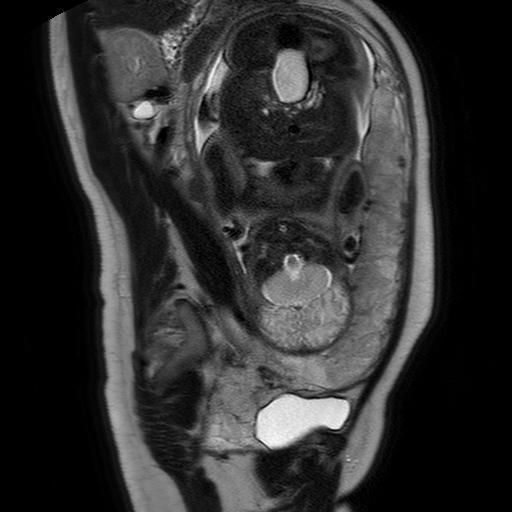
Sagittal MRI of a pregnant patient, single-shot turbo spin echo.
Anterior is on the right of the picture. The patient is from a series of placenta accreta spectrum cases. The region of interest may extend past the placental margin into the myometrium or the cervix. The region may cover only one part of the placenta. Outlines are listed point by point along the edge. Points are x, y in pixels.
Measurements: The placenta accreta region of interest fills about 6% of the picture.
Placenta accreta region of interest: outline (378, 65) (374, 77) (377, 88) (371, 97) (372, 125) (362, 146) (370, 203) (361, 230) (362, 255) (354, 271) (353, 319) (342, 342) (329, 352) (310, 357) (274, 350) (258, 337) (287, 392) (313, 397) (321, 391) (363, 382) (394, 329) (403, 286) (413, 141) (398, 88).